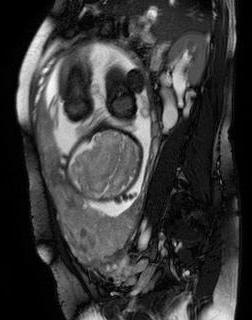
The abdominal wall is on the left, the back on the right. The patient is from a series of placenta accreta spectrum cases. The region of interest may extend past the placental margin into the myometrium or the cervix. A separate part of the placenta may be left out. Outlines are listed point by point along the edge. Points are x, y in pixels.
Sagittal MRI of a pregnant patient, balanced steady-state free precession.
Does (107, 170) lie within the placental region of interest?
No.
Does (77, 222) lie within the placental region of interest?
Yes, it is inside.
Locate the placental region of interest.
Placental region of interest: outline (42, 99) (59, 158) (58, 176) (86, 208) (111, 219) (128, 211) (142, 195) (140, 220) (128, 248) (98, 266) (77, 262) (62, 235) (37, 145) (34, 123).